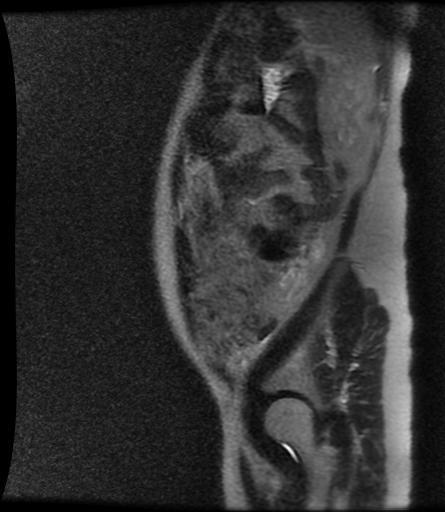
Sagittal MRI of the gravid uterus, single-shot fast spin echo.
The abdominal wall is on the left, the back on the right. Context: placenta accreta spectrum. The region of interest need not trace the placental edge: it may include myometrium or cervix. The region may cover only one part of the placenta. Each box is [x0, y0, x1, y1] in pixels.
Region of interest for placenta accreta: box [183, 167, 279, 351].
The region fills about 5% of the picture. At its thickest the region measures about 45% of its long extent.